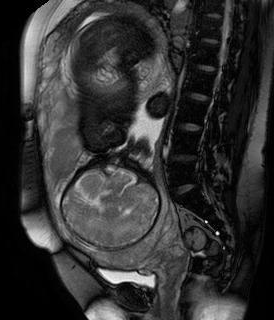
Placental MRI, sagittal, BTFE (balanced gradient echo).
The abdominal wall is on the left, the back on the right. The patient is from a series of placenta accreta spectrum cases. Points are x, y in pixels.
{"amniotic fluid": "(145, 127)", "maternal vertebral body": "(186, 143)", "placenta": "(62, 154)", "fetal brain": "(138, 222) and (97, 232)"}